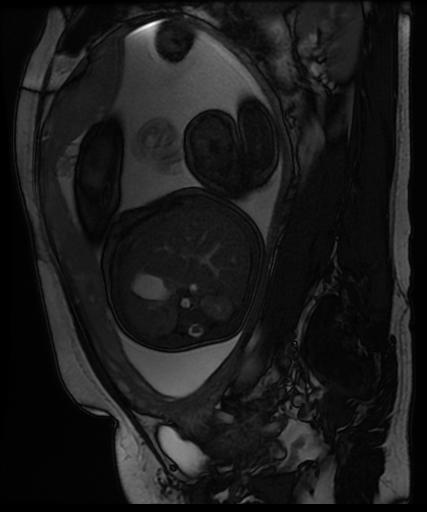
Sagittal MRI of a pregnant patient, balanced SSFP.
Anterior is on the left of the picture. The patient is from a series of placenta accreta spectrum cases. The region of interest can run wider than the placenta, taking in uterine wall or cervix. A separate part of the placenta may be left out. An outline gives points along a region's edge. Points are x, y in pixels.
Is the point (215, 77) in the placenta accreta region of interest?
No, it is outside.
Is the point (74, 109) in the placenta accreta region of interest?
Yes, it lies within the region.
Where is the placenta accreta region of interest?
Placenta accreta region of interest: outline (121, 26) (119, 78) (113, 100) (57, 158) (57, 184) (74, 225) (93, 255) (105, 310) (120, 347) (133, 368) (160, 395) (189, 396) (239, 350) (242, 362) (233, 379) (211, 413) (195, 423) (159, 418) (139, 411) (116, 391) (95, 354) (64, 280) (43, 216) (39, 190) (40, 154) (50, 107) (57, 94) (79, 77) (92, 48).